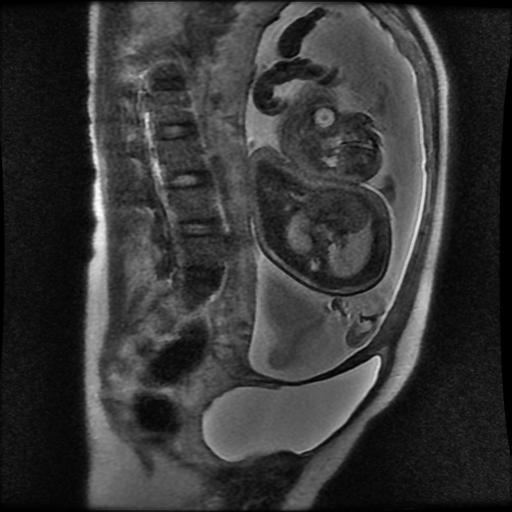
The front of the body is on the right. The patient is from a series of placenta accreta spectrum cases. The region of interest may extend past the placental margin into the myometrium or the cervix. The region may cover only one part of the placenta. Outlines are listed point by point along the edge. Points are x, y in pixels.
Placental MRI, sagittal, single-shot TSE.
Region of interest for placenta accreta: outline (268, 9) (234, 17) (209, 61) (205, 134) (218, 169) (230, 227) (227, 275) (213, 312) (214, 351) (205, 367) (213, 385) (240, 385) (250, 380) (244, 354) (253, 308) (254, 266) (240, 125) (252, 46) (268, 19) (280, 10).
The region fills about 5% of the picture. From top to bottom the region covers roughly 75% of the picture.